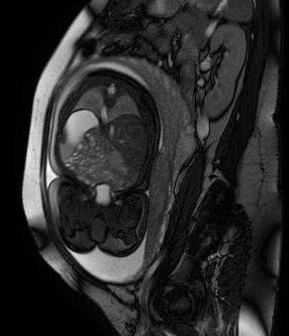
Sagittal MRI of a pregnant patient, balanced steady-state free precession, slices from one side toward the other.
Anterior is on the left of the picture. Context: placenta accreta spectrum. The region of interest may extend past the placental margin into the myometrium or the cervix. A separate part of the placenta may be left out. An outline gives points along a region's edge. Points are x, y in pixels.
Image 1: placenta accreta region of interest, outline 159,151 168,165 168,172 163,211 157,241 155,249 147,264 150,199.
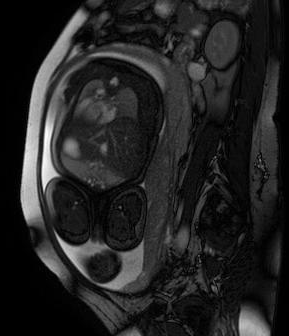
Image 2: region of interest, outline 167,126 173,143 176,169 158,269 149,285 136,293 118,291 135,282 143,270 149,219 146,190 148,170.
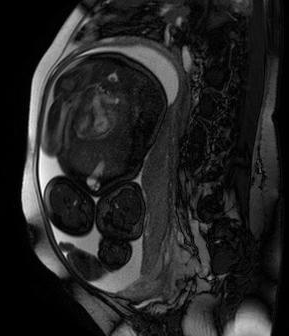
Image 3: region of interest, outline 182,96 185,97 170,193 172,257 168,294 163,292 138,302 132,301 118,295 137,279 141,271 147,205 143,172 169,107.
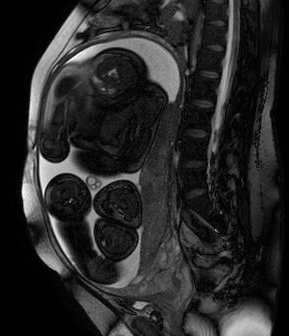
Image 4: region of interest, outline 182,101 169,157 168,198 169,212 174,216 179,245 194,285 187,306 172,314 153,301 116,295 126,289 139,267 143,230 143,193 139,176 153,147 163,113 170,103.
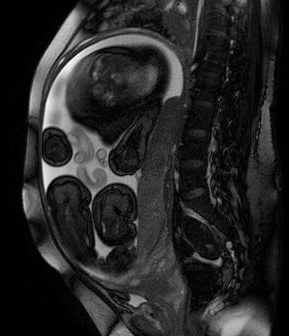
Image 5: region of interest, outline 173,98 183,98 183,104 171,183 171,242 185,284 183,299 175,307 122,285 133,276 138,262 139,184 150,140 162,108.
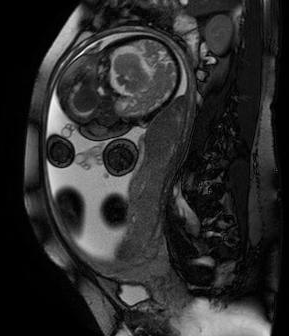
Image 6: region of interest, outline 184,94 192,108 190,128 167,192 162,222 169,269 150,281 122,282 114,275 118,252 127,237 131,182 142,168 152,120.
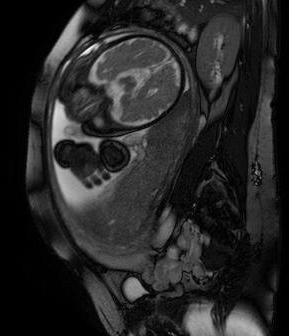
Image 7: region of interest, outline 189,89 198,89 196,132 160,208 150,252 137,267 102,263 78,244 59,203 80,215 107,200 142,159 151,129.
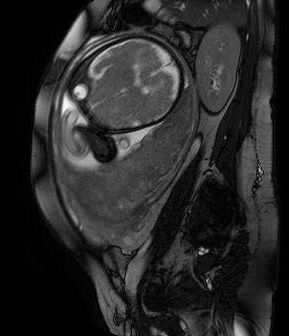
Image 8: region of interest, outline 192,84 198,99 196,133 181,165 150,210 126,222 94,218 67,192 59,176 59,161 70,169 87,172 128,156 170,118 181,105 185,88.
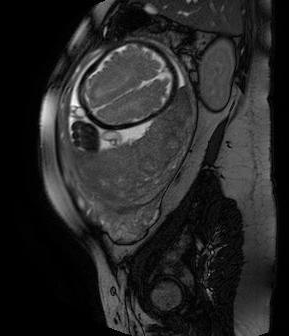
Image 9: region of interest, outline 192,84 198,106 196,131 161,197 118,211 93,203 77,182 62,141 80,153 101,153 130,144 168,110 183,88.
The region is largest on image 7.